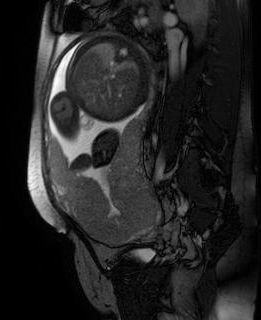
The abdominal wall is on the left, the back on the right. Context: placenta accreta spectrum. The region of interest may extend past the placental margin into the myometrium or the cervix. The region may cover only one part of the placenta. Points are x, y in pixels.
Sagittal MRI of a pregnant patient, balanced turbo field echo.
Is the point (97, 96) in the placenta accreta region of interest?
No, it is outside.
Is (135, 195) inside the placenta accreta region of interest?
Yes, it lies within the region.
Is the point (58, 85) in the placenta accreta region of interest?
No, it is outside.